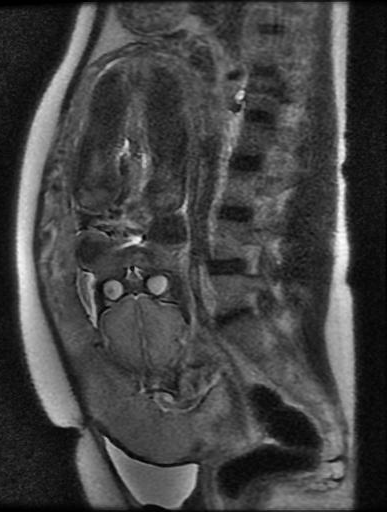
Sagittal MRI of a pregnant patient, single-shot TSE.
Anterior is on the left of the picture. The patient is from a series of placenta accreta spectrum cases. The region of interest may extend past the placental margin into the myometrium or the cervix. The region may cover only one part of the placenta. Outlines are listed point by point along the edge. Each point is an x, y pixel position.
The region of interest for placenta accreta takes up about 8% of the picture's area.
Region of interest for placenta accreta: outline 60,211 72,213 75,282 106,363 165,413 199,408 233,368 262,434 245,451 218,465 151,462 94,426 64,362 36,264 41,226.